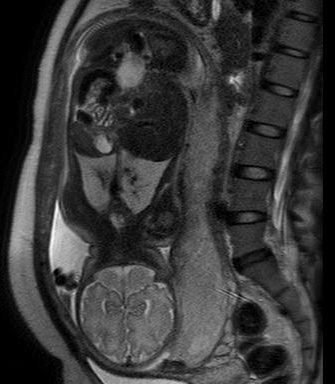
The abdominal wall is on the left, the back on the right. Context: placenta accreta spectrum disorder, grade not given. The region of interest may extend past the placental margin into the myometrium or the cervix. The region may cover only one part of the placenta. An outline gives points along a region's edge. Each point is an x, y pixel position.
MRI of the pelvis in pregnancy, sagittal plane, single-shot turbo spin echo (ssh-TSE).
At its thickest the placental region of interest measures about 20% of its long extent.
Placental region of interest: outline 209,82 220,87 226,123 216,198 236,290 232,343 244,371 233,379 192,380 170,370 166,360 184,314 173,261 188,210 181,180 197,109.